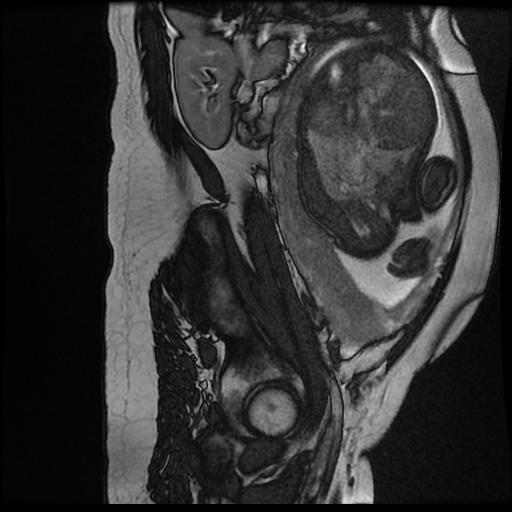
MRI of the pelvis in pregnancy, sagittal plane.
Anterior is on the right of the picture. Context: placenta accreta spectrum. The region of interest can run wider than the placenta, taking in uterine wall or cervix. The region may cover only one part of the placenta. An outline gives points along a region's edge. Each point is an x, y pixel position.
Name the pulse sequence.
Balanced turbo field echo.
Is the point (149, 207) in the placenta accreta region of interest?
No, it lies outside the region.
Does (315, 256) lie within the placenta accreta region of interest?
Yes, it is inside.
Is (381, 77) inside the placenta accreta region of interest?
No, it lies outside the region.
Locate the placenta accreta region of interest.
Placenta accreta region of interest: outline 309,60 280,101 269,157 273,204 302,280 334,338 351,349 397,333 416,313 440,275 456,206 423,285 391,308 369,298 346,274 335,246 304,209 295,182 295,119.